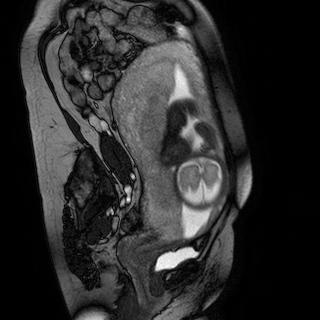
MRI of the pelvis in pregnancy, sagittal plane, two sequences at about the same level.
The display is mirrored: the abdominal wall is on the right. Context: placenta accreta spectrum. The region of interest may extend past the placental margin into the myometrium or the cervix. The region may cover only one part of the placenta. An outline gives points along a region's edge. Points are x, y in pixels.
Image 1, balanced SSFP: region of interest for placenta accreta, outline 158,45 142,50 124,68 111,102 111,114 140,175 140,229 120,238 116,250 128,270 159,251 181,244 180,202 173,191 171,172 157,157 173,62 169,51.
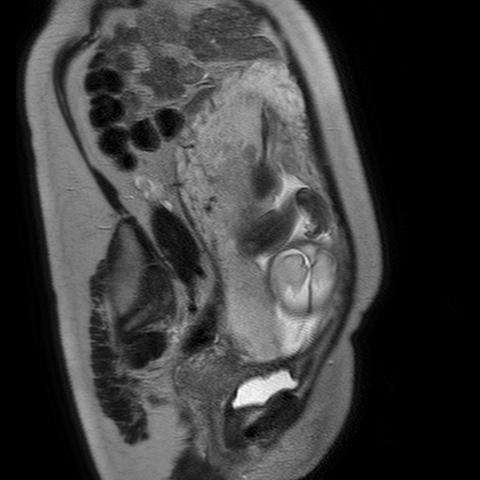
Image 2, single-shot fast spin echo: region of interest, outline 240,66 197,101 178,147 176,180 222,286 218,348 234,362 253,366 274,360 276,345 266,284 235,241 247,208 245,156 257,113 257,85.